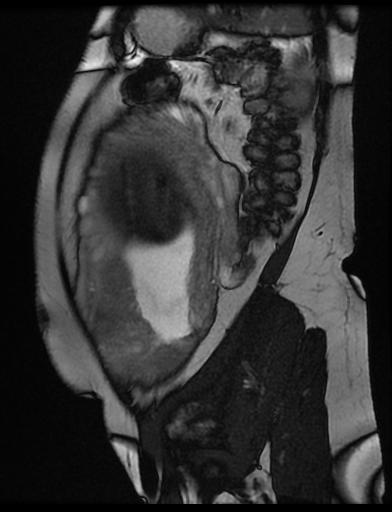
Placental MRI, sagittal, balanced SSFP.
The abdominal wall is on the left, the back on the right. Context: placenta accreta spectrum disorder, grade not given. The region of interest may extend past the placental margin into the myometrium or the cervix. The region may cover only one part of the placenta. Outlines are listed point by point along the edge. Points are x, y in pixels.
Position of the region of interest for placenta accreta: outline (109, 256) (122, 258) (135, 303) (157, 340) (175, 342) (199, 331) (189, 357) (154, 387) (129, 385) (115, 378) (90, 334) (87, 302).
- At its thickest the region measures about 40% of its long extent.